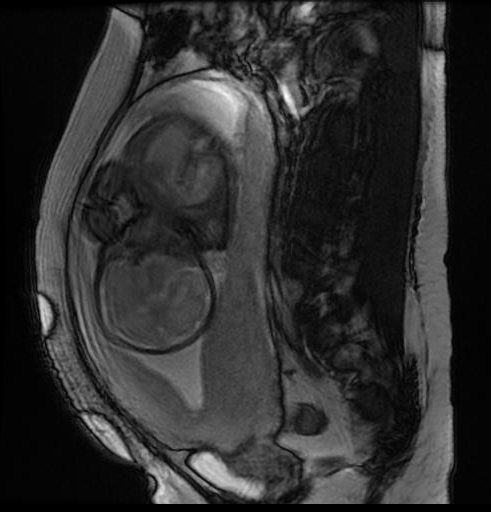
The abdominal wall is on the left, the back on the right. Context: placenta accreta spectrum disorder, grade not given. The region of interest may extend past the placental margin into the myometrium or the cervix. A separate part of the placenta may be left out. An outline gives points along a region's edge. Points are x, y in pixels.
Sagittal MRI of the gravid uterus, balanced turbo field echo.
The placental region of interest spans about 55% of the picture's height. It fills about 9% of the picture.
Position of the placental region of interest: outline 269,199 265,304 280,383 274,440 295,452 296,469 294,480 283,483 238,475 213,450 162,444 99,380 87,338 150,371 184,407 204,408 202,351 222,306 229,256 241,226.